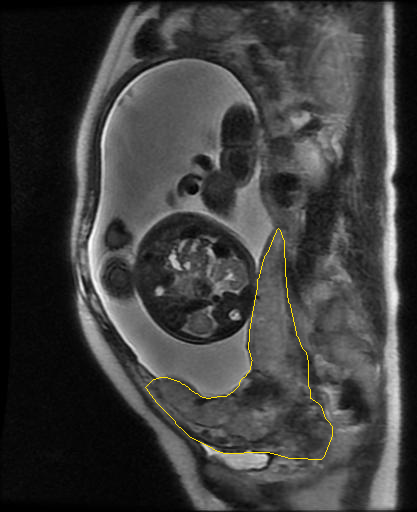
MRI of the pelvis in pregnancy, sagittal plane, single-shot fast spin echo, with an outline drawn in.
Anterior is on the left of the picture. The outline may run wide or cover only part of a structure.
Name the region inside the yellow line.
The placenta accreta region of interest. It is at most about 35% as thick as it is long.